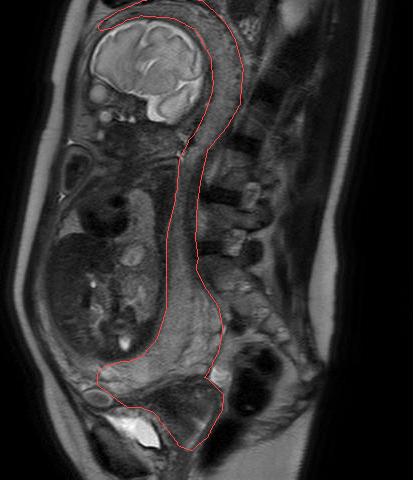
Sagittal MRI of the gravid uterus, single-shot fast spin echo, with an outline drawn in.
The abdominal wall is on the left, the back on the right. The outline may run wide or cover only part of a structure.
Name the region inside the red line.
The region of interest for placenta accreta. It takes up about 10% of the picture's area.